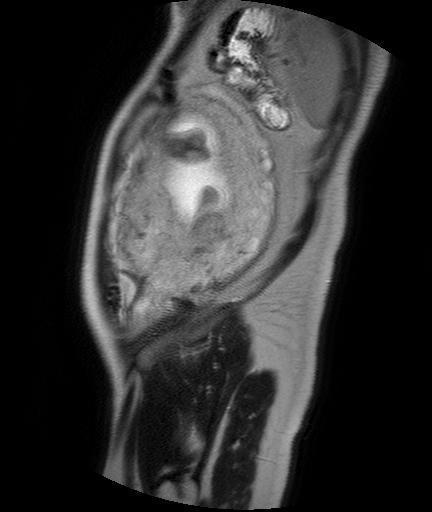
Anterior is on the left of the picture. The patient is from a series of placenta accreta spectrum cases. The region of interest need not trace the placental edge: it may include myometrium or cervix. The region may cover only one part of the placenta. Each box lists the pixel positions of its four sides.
MRI of the pelvis in pregnancy, sagittal plane, single-shot turbo spin echo.
The region of interest for placenta accreta fills about 4% of the picture.
Region of interest for placenta accreta: box left=105, top=182, right=227, bottom=291.